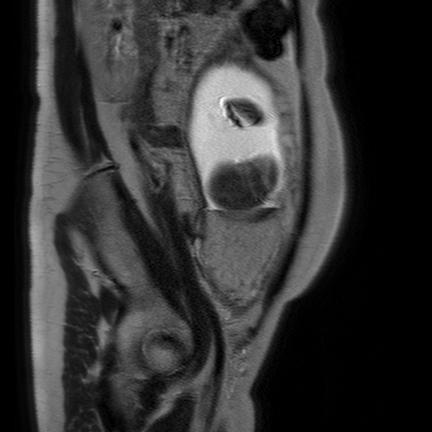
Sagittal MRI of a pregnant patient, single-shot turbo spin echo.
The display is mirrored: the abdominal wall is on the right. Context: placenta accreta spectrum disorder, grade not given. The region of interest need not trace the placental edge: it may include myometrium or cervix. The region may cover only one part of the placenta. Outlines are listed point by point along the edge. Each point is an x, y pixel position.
Measurements: The placenta accreta region of interest takes up about 3% of the picture's area.
Position of the placenta accreta region of interest: outline 207,210 198,231 201,265 227,304 241,305 257,294 294,229 282,212 265,221 242,222.